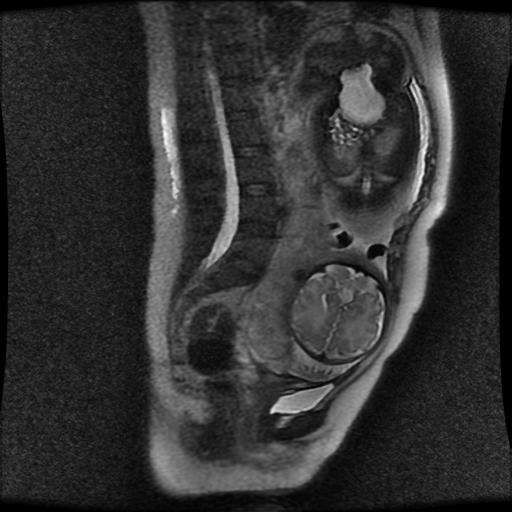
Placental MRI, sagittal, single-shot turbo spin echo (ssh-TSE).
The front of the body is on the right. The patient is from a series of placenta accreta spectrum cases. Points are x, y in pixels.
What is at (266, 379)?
Cervix.
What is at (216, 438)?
Rectum or sigmoid colon.
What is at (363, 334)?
Fetal brain.
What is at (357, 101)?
Fetal trunk.